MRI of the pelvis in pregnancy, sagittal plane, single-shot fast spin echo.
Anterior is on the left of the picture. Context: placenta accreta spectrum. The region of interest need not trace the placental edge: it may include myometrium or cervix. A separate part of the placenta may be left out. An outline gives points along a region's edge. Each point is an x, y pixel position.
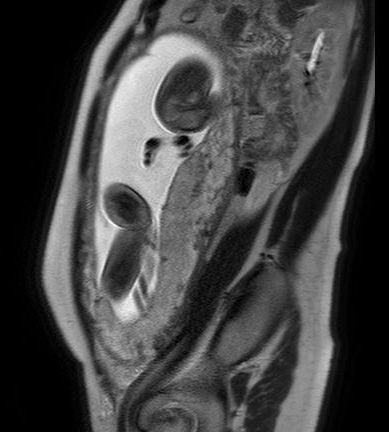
The placental region of interest spans about 50% of the picture's height.
Position of the placental region of interest: outline 217,149 235,153 232,178 173,330 154,356 126,364 106,348 96,322 83,311 80,295 100,296 122,325 140,319 157,292 161,216 179,168 192,154.